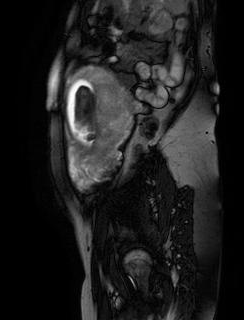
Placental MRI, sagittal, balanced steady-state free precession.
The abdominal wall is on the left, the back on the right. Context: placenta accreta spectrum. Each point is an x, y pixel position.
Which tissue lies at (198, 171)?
Gluteal muscle.
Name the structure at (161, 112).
Maternal bowel.
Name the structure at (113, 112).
Placenta.
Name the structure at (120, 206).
Iliopsoas muscle.
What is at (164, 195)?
Hip bone.